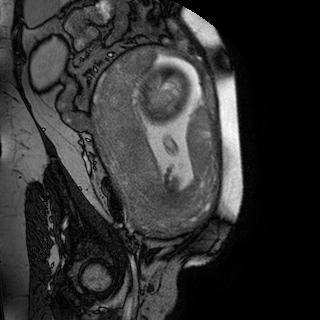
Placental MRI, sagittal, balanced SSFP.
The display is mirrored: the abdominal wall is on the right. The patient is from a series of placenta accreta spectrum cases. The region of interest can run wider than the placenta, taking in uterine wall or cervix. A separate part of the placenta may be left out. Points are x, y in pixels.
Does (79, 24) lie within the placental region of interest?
No.
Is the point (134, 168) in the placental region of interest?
Yes, it is inside.
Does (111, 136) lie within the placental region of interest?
Yes, it is inside.